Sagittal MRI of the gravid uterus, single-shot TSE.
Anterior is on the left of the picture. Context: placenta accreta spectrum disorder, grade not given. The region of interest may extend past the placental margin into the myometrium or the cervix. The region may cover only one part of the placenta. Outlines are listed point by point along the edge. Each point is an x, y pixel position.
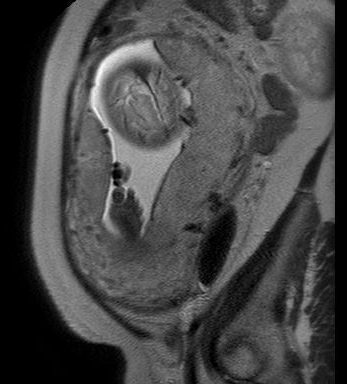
Placental region of interest: outline 159,34 204,43 234,66 254,100 253,146 233,193 198,240 184,299 172,307 144,307 100,294 76,270 67,237 63,183 67,148 88,114 109,150 98,217 106,238 129,249 146,239 171,164 196,128 194,98 167,62.
From top to bottom the region covers roughly 70% of the picture. It takes up about 18% of the picture's area.